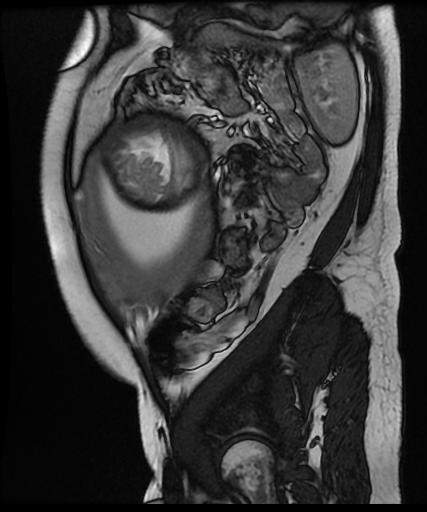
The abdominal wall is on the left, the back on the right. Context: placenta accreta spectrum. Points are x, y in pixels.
Placental MRI, sagittal, balanced SSFP.
Maternal bowel: (231, 107).
Maternal kidney: (338, 125).
Placenta: (117, 272).
Myometrium: (160, 296).